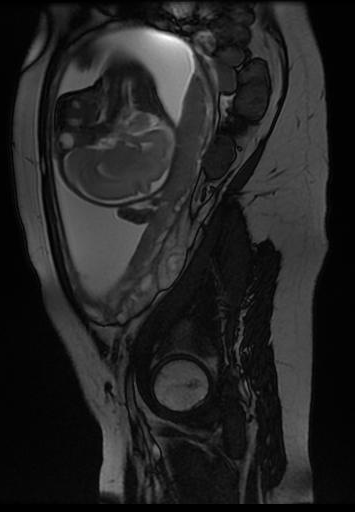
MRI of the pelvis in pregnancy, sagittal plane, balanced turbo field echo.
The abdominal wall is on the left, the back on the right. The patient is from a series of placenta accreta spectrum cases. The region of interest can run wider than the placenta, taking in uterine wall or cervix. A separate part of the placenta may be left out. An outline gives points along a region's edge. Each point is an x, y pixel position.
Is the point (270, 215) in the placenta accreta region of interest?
No, it is outside.
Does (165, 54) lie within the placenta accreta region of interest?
No.
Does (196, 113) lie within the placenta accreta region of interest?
Yes, it lies within the region.
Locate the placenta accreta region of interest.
Placenta accreta region of interest: outline 197,75 210,93 214,117 189,201 155,259 150,298 125,321 113,321 107,305 124,284 164,197 184,99.